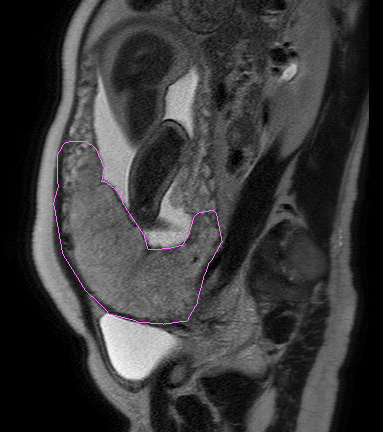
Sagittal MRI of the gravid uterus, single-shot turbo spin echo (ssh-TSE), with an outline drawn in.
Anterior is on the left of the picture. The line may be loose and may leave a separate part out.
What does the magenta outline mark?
The placental region of interest. It is at most about 35% as thick as it is long. From top to bottom the region covers roughly 40% of the picture.